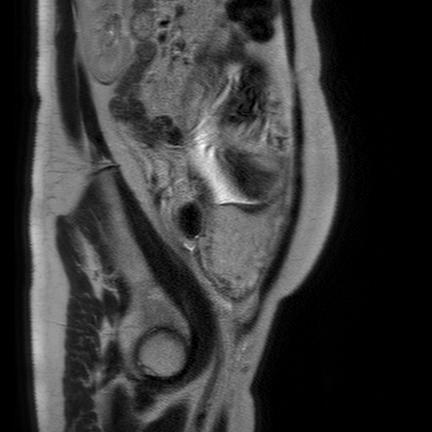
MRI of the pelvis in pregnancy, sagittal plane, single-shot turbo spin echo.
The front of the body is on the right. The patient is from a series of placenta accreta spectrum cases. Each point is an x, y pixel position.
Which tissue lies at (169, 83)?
Maternal bowel.
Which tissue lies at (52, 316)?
Subcutaneous fat.
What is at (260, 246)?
Placenta.
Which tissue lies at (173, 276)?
Iliopsoas muscle.
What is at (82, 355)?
Gluteal muscle.